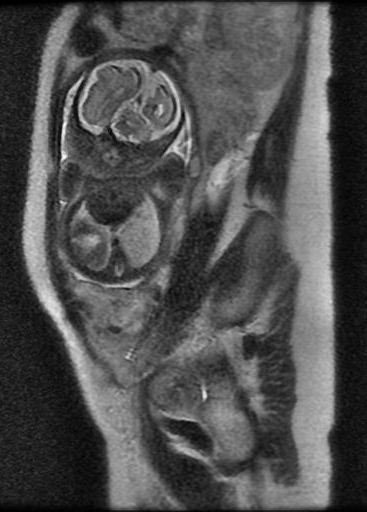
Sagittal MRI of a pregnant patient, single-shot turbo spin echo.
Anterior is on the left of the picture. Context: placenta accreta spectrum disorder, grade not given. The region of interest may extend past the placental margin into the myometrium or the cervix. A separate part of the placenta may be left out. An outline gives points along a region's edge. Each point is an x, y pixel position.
Region of interest for placenta accreta: outline 165,262 156,314 132,336 99,327 78,310 63,269 69,269 96,289 131,289 146,281.
The region takes up about 2% of the picture's area.